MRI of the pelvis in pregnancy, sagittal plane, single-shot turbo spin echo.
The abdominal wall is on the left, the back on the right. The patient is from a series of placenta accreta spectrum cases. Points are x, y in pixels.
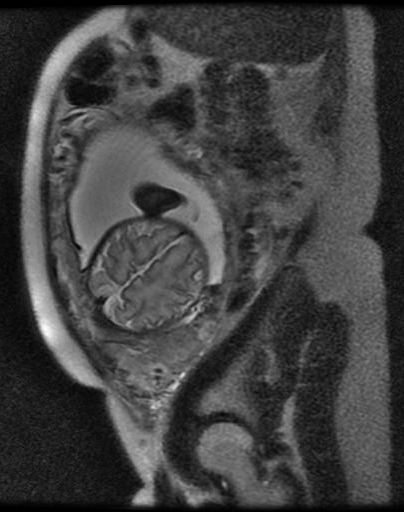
Maternal bowel: (177, 109) and (235, 129).
Amniotic fluid: (106, 199).
Subcutaneous fat: (355, 249) and (357, 419).
Hip bone: (298, 314).
Gluteal muscle: (326, 362) and (322, 460).